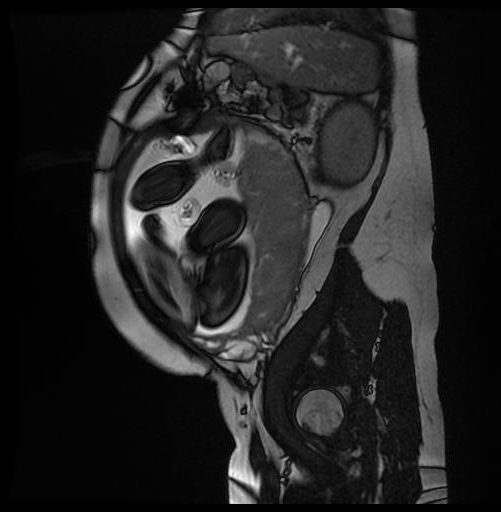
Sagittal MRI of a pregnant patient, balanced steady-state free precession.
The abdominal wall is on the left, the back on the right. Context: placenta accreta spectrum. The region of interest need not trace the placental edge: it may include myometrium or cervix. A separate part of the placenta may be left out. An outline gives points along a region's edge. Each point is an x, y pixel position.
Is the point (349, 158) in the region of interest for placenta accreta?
No, it lies outside the region.
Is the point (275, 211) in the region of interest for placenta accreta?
Yes, it is inside.
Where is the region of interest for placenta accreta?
Region of interest for placenta accreta: outline 255,125 276,135 300,165 309,238 295,303 275,338 245,359 221,357 202,341 229,337 248,309 255,255 238,168 246,133.